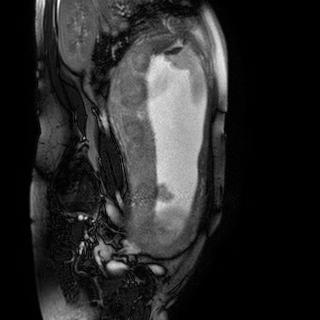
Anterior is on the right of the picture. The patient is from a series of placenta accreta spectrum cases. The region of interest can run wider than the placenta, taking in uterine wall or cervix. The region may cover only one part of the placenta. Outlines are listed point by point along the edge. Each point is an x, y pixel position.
Placental MRI, sagittal, balanced SSFP.
Position of the placenta accreta region of interest: outline (169, 32) (157, 32) (142, 37) (124, 51) (112, 72) (108, 97) (110, 128) (121, 153) (128, 181) (123, 212) (124, 228) (136, 244) (150, 254) (162, 248) (153, 236) (151, 227) (155, 194) (155, 148) (145, 113) (143, 76) (148, 57) (174, 41) (174, 36).
The region fills about 7% of the picture. It spans about 70% of the picture's height.